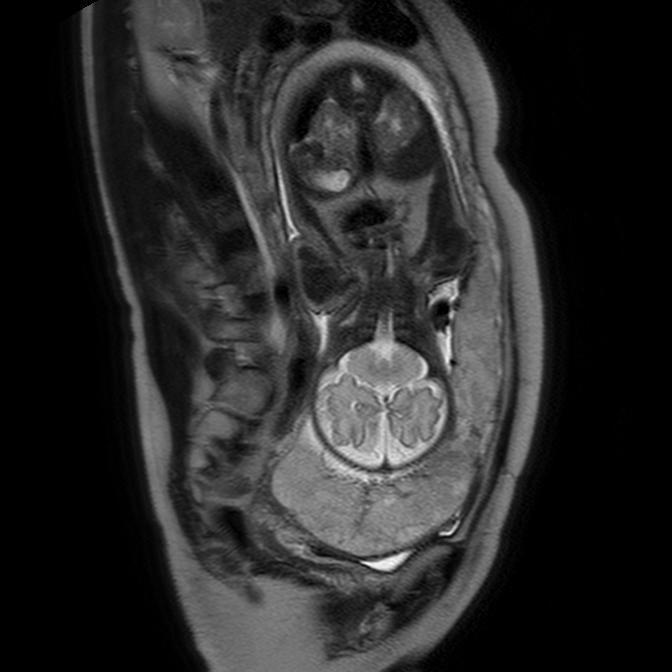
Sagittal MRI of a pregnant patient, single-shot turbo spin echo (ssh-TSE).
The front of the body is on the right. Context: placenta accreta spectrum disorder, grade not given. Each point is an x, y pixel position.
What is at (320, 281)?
Fetal limb.
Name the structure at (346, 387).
Fetal brain.
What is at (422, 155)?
Fetal trunk.
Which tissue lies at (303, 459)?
Placenta.